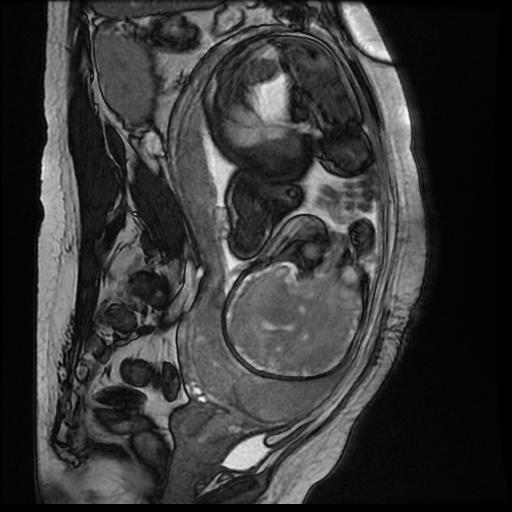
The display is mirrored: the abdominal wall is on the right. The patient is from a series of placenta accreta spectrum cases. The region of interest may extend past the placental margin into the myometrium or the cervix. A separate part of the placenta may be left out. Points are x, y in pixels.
Sagittal MRI of the gravid uterus, balanced SSFP.
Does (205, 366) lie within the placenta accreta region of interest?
Yes, it is inside.
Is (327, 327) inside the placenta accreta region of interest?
No, it lies outside the region.